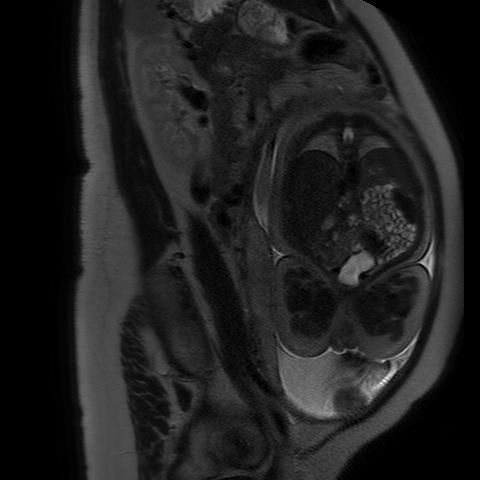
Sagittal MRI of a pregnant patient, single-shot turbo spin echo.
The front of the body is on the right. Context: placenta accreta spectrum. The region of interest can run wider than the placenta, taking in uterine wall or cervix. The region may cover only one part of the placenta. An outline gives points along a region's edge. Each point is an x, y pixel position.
The region of interest for placenta accreta spans about 40% of the picture's height. It fills about 1% of the picture.
{"region of interest for placenta accreta": "outline 246,208 243,250 256,349 269,380 279,389 267,298 270,266 267,248 259,227"}